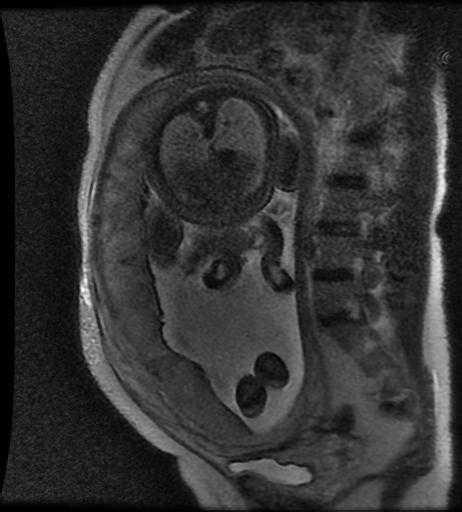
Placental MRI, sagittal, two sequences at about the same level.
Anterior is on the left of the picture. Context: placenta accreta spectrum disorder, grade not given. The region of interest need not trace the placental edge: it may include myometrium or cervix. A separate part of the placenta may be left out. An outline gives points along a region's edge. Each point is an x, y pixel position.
Image 1, single-shot fast spin echo: placental region of interest, outline (108, 169) (129, 184) (139, 210) (149, 287) (163, 342) (189, 358) (227, 412) (277, 447) (250, 453) (206, 450) (165, 418) (114, 346) (93, 278) (97, 216).
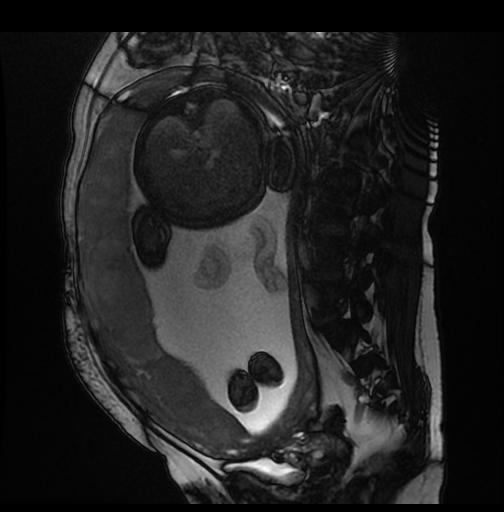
Image 2, BTFE (balanced gradient echo): region of interest, outline (121, 116) (139, 120) (126, 168) (127, 245) (144, 282) (158, 346) (264, 442) (257, 457) (223, 458) (176, 436) (120, 383) (99, 340) (77, 265) (73, 211) (90, 148).